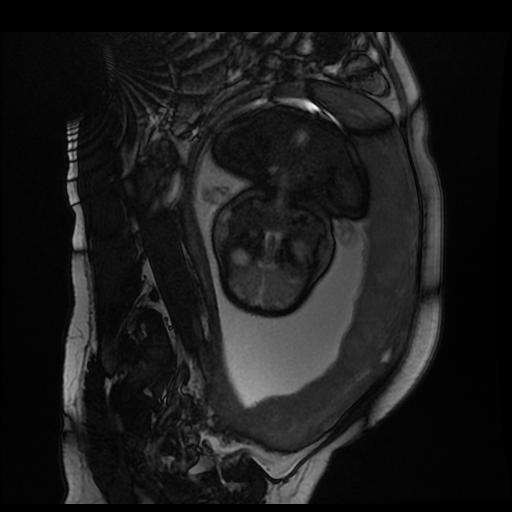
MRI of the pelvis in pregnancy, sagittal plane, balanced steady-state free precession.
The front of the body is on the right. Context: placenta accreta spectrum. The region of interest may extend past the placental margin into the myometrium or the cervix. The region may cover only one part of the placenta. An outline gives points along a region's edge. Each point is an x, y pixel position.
The region of interest for placenta accreta fills about 7% of the picture.
Position of the region of interest for placenta accreta: outline 398,134 358,139 369,170 373,226 352,326 339,351 313,381 234,414 251,439 269,449 299,448 328,430 409,334 419,207.